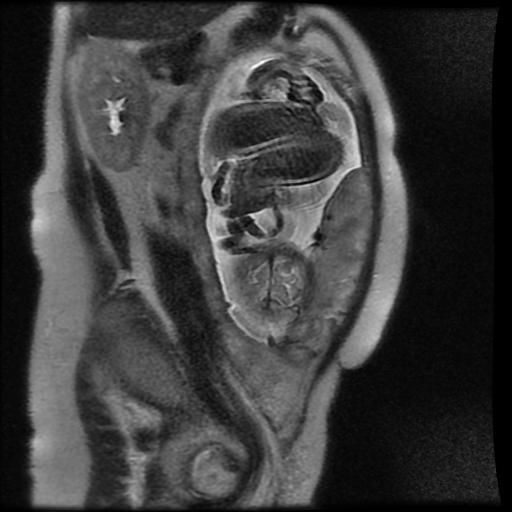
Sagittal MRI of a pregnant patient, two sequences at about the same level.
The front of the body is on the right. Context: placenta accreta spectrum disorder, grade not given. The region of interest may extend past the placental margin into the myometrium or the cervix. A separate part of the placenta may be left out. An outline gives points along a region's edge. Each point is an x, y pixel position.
Image 1, single-shot TSE: region of interest for placenta accreta, outline 196,93 184,115 179,154 192,251 205,269 213,314 252,387 270,413 284,415 298,398 307,365 327,344 349,308 368,245 370,170 359,170 345,179 328,204 307,300 292,334 276,347 242,336 217,290 204,232 194,149.
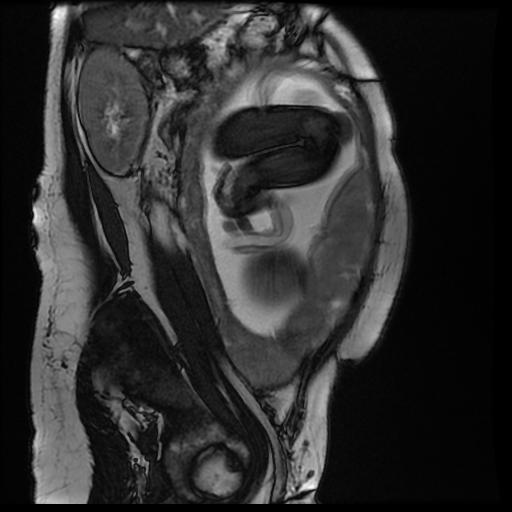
Image 2, balanced steady-state free precession: region of interest, outline 193,130 183,156 183,214 190,252 207,287 214,319 226,346 247,379 268,388 287,381 322,345 347,309 361,279 371,241 373,211 366,155 354,166 337,194 313,261 310,282 298,306 287,324 265,342 249,335 225,315 207,268 197,195.